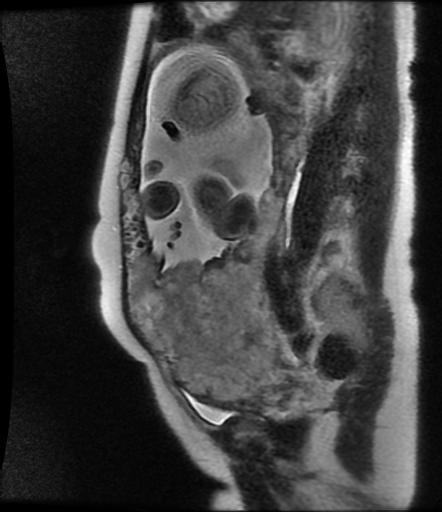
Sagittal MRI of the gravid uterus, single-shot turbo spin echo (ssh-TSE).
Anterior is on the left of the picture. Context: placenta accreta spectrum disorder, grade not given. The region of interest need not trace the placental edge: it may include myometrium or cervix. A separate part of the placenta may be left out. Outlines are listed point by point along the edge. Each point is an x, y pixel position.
From top to bottom the region of interest for placenta accreta covers roughly 45% of the picture. It fills about 9% of the picture.
{"region of interest for placenta accreta": "outline (270, 188) (281, 200) (265, 255) (264, 292) (297, 362) (289, 393) (267, 408) (196, 399) (126, 315) (131, 253) (137, 245) (153, 256) (153, 280) (160, 283) (183, 261) (204, 273) (228, 265) (251, 237)"}